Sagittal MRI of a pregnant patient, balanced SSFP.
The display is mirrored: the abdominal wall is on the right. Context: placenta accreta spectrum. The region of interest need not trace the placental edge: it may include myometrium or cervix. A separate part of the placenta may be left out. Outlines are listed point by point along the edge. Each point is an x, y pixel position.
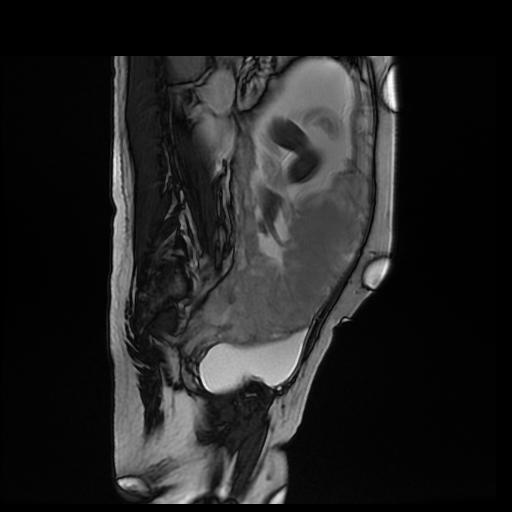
Position of the placental region of interest: outline 242,129 229,181 233,262 227,275 203,294 188,317 195,358 218,342 252,347 282,341 307,326 355,256 369,220 367,193 338,193 307,204 293,218 295,245 287,250 281,272 273,259 260,252 250,190 252,151 250,138.
The region fills about 7% of the picture. It spans about 45% of the picture's height.